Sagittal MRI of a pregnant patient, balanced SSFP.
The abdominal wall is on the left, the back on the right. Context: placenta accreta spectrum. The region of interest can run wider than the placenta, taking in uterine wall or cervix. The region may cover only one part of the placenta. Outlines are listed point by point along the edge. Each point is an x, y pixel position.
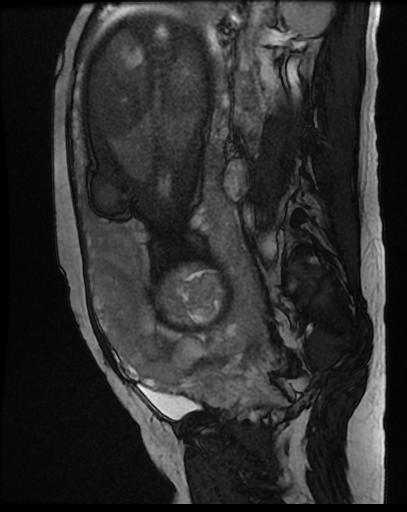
The placental region of interest spans about 50% of the picture's height. It takes up about 10% of the picture's area.
Placental region of interest: outline (215, 141) (221, 145) (222, 191) (261, 282) (265, 322) (275, 348) (268, 382) (284, 403) (206, 407) (184, 395) (143, 386) (127, 374) (96, 319) (85, 264) (85, 230) (78, 212) (81, 196) (103, 221) (129, 228) (136, 235) (145, 257) (153, 328) (161, 341) (197, 337) (204, 343) (233, 311) (232, 278) (217, 252) (206, 216).